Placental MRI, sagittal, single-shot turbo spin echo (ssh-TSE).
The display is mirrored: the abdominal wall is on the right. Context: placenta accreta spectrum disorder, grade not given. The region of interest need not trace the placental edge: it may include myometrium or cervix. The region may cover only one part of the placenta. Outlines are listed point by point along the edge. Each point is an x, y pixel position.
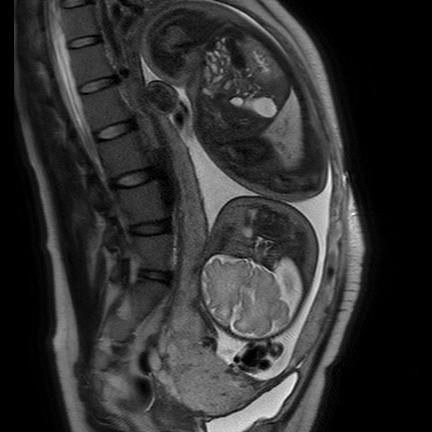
Measurements: The placenta accreta region of interest spans about 70% of the picture's height. It fills about 7% of the picture.
Placenta accreta region of interest: outline (155, 115) (168, 146) (177, 184) (180, 228) (172, 301) (148, 352) (150, 376) (156, 393) (151, 411) (158, 418) (171, 421) (209, 417) (243, 406) (278, 380) (302, 356) (319, 334) (339, 265) (333, 245) (322, 288) (314, 303) (305, 333) (280, 376) (267, 380) (249, 380) (231, 369) (207, 345) (195, 303) (203, 249) (204, 212) (194, 183) (192, 167) (174, 127).